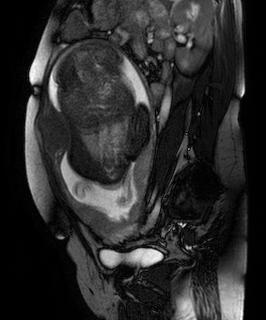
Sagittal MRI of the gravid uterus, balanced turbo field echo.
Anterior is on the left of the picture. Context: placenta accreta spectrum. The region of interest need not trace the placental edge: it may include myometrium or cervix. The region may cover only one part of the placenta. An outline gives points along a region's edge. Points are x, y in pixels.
From top to bottom the region of interest for placenta accreta covers roughly 30% of the picture.
{"region of interest for placenta accreta": "outline 152,141 155,142 153,166 138,223 137,235 133,239 126,239 116,243 103,242 89,226 76,216 66,198 64,189 82,205 100,210 110,219 127,223 130,218 131,208 137,200 134,177 137,158"}